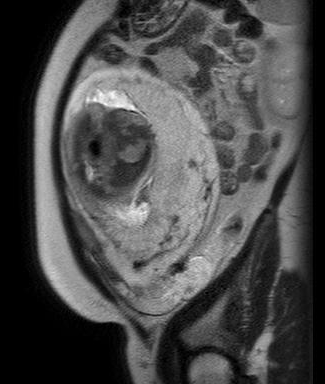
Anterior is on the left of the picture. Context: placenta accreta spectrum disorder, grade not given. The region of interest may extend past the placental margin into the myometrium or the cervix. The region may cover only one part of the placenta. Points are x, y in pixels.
Sagittal MRI of a pregnant patient, single-shot turbo spin echo.
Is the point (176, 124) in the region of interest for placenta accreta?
Yes, it lies within the region.
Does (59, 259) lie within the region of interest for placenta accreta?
No, it is outside.
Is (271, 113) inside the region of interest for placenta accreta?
No, it is outside.